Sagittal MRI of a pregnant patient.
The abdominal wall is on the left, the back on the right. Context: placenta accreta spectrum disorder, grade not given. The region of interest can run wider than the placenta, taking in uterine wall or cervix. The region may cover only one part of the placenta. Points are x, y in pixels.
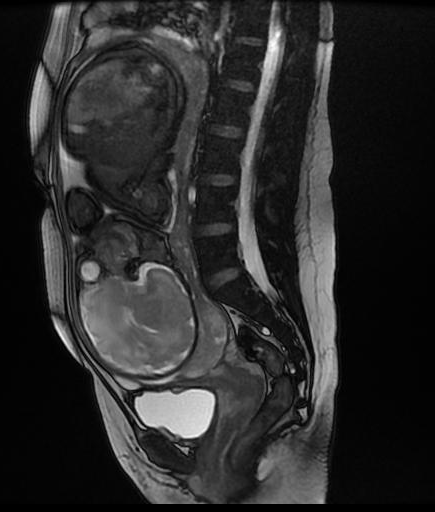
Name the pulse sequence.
Balanced SSFP.
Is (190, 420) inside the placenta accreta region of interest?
No, it is outside.
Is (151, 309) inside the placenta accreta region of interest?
No, it lies outside the region.